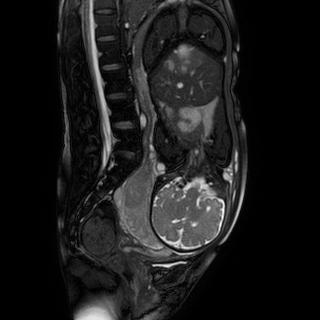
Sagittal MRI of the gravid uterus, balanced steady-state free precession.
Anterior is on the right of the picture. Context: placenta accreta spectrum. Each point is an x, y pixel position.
Position of the fetal limb: (212, 37).
Position of the maternal vertebral body: (116, 52) and (122, 109).
Position of the fetal trunk: (205, 71).
Position of the fetal face or neck: (173, 159).
Position of the fetal brain: (194, 236).